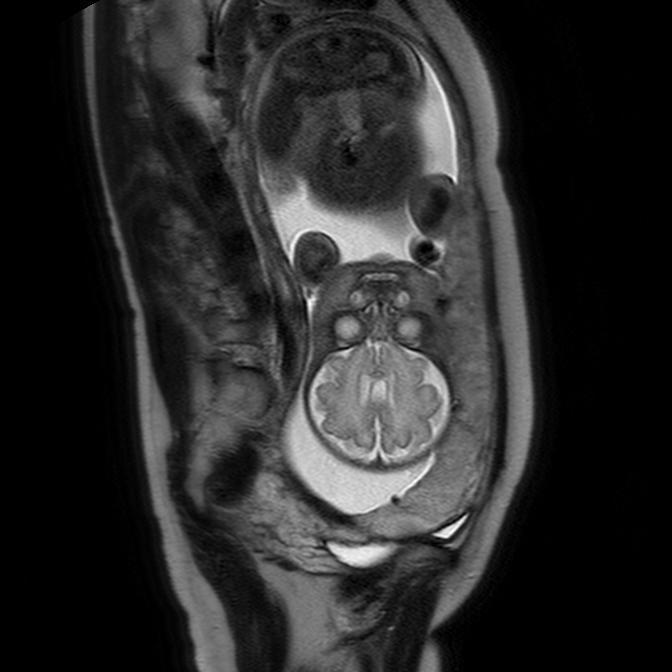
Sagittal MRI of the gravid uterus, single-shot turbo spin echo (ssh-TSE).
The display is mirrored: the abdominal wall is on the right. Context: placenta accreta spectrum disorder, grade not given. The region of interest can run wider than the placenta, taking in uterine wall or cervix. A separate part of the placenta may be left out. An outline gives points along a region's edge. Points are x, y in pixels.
The placental region of interest spans about 60% of the picture's height. It fills about 4% of the picture.
{"placental region of interest": "outline (461, 136) (455, 235) (443, 285) (448, 369) (456, 400) (455, 435) (427, 480) (384, 509) (358, 516) (332, 513) (317, 505) (284, 460) (280, 456) (275, 459) (294, 508) (344, 545) (385, 545) (431, 533) (463, 511) (493, 449) (490, 294) (480, 217)"}